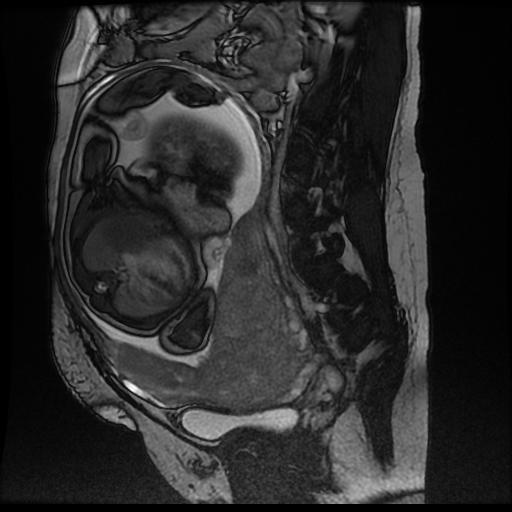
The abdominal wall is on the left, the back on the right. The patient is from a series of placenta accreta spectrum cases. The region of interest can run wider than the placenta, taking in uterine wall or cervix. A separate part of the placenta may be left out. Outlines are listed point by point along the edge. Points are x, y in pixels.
Placental MRI, sagittal.
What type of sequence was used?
Balanced steady-state free precession.
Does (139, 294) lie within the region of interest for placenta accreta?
No.
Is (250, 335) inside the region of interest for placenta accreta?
Yes, it is inside.
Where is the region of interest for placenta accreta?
Region of interest for placenta accreta: outline 261,207 264,243 314,338 338,362 341,393 317,412 244,414 203,405 158,408 144,401 120,383 118,343 194,366 211,336 232,228.